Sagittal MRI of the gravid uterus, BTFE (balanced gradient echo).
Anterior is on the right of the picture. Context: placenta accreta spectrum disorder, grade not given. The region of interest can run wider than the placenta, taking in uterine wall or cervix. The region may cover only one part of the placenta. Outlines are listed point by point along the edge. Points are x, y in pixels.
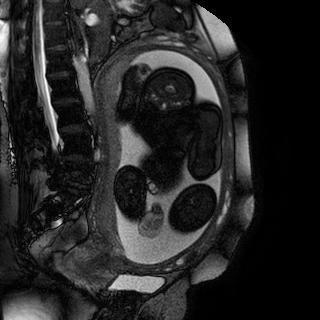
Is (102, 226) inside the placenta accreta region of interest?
Yes, it lies within the region.
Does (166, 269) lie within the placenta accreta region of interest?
No.
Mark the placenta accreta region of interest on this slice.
Placenta accreta region of interest: outline (137, 39) (123, 44) (110, 54) (96, 74) (93, 89) (101, 151) (88, 210) (87, 239) (57, 259) (62, 275) (92, 291) (114, 280) (122, 265) (110, 187) (119, 155) (119, 139) (112, 115) (120, 76) (133, 55) (145, 44).